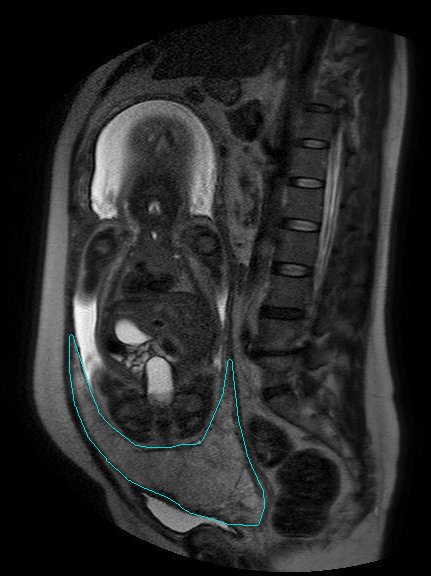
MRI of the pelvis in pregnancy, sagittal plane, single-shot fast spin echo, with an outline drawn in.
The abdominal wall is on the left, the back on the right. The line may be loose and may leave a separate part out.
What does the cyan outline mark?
The placental region of interest. From top to bottom the region covers roughly 30% of the picture. It takes up about 5% of the picture's area.